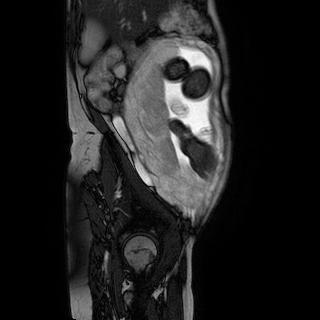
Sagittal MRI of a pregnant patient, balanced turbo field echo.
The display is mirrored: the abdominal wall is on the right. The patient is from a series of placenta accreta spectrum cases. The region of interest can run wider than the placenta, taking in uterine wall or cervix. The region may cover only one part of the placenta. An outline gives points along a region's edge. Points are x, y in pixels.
Placenta accreta region of interest: outline (169, 35) (157, 38) (142, 53) (131, 72) (123, 104) (125, 121) (145, 167) (163, 180) (175, 178) (176, 173) (176, 153) (169, 142) (159, 75) (161, 63) (176, 50) (176, 40).
From top to bottom the region covers roughly 45% of the picture. It is at most about 30% as thick as it is long.